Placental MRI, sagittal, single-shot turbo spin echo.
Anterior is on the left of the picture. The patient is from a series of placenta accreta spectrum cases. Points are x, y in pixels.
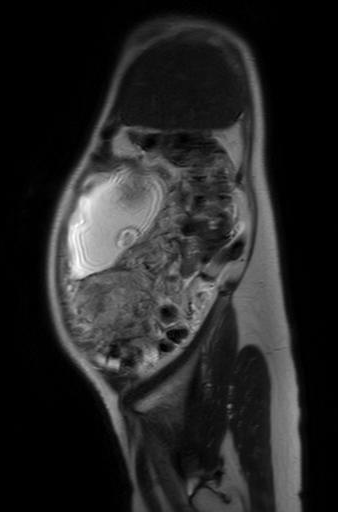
Position of the maternal liver: (179, 84).
Position of the maternal bowel: (184, 141).
Position of the amniotic fluid: (96, 232).
Position of the placenta: (75, 297).
Position of the subcutaneous fat: (255, 317).
Position of the gluteal muscle: (248, 379).
Position of the hip or thigh muscle: (160, 471).